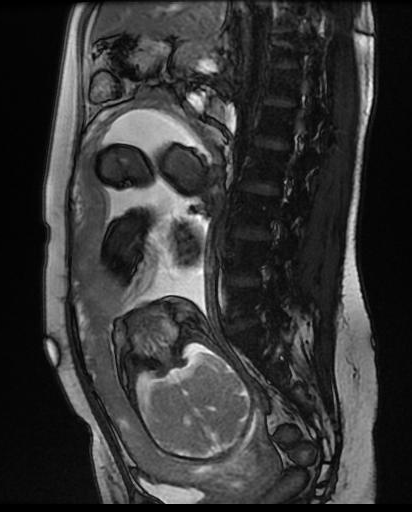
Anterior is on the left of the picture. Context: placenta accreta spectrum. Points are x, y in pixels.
MRI of the pelvis in pregnancy, sagittal plane, balanced turbo field echo.
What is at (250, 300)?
Maternal vertebral body.
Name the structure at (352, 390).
Subcutaneous fat.
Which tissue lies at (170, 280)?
Amniotic fluid.